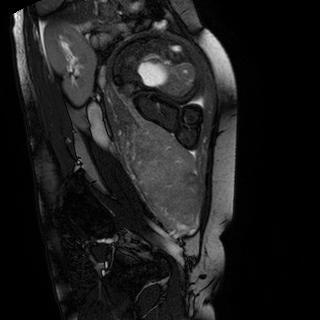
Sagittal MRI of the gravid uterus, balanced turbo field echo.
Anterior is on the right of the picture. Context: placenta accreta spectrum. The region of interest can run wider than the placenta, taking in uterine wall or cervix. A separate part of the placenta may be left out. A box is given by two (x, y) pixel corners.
- The placental region of interest fills about 7% of the picture.
Placental region of interest: box (115, 122)-(204, 237).